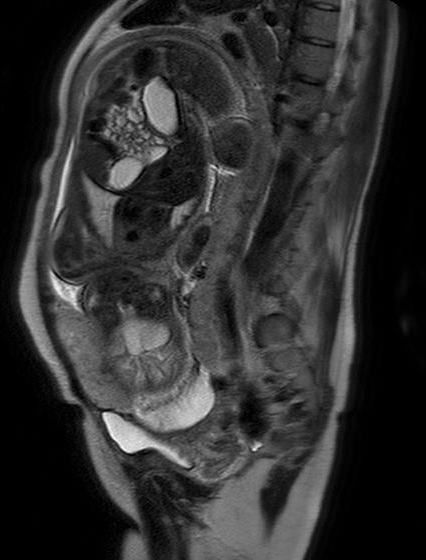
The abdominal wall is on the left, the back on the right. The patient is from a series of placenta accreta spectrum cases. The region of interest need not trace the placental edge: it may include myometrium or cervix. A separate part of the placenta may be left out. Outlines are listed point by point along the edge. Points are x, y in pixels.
Placental MRI, sagittal, single-shot turbo spin echo.
Region of interest for placenta accreta: outline 259,169 259,192 252,213 229,250 216,281 219,335 231,376 233,421 240,435 241,453 229,465 212,469 198,463 170,436 152,432 130,416 86,399 57,337 54,307 58,298 84,317 94,333 103,368 114,377 130,410 143,425 169,434 200,424 214,408 215,383 192,344 192,294 210,266 210,249 219,230 223,175.
- The region takes up about 5% of the picture's area.
- It spans about 55% of the picture's height.